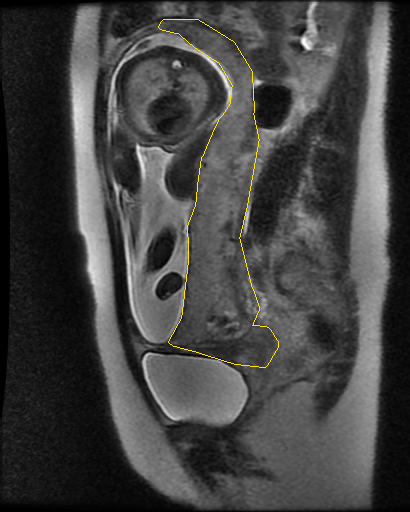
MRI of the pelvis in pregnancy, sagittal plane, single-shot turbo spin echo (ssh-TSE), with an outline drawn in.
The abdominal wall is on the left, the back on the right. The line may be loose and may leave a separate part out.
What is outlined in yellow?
The placental region of interest. From top to bottom the region covers roughly 65% of the picture. It is at most about 20% as thick as it is long.